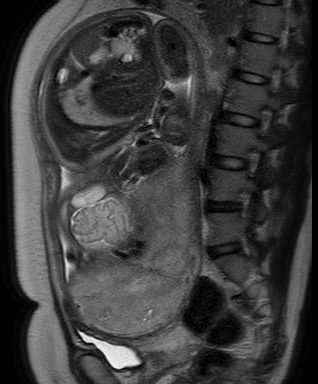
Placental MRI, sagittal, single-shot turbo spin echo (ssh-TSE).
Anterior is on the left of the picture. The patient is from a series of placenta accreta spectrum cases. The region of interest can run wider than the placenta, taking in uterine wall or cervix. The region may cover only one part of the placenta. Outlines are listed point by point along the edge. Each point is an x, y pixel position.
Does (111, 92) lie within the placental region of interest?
No, it is outside.
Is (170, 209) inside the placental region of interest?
Yes, it is inside.
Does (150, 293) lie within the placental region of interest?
Yes, it is inside.
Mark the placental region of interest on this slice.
Placental region of interest: outline 182,159 198,161 200,269 183,304 177,332 143,346 92,332 72,316 66,295 68,275 98,255 126,261 140,255 146,233 136,191 148,176.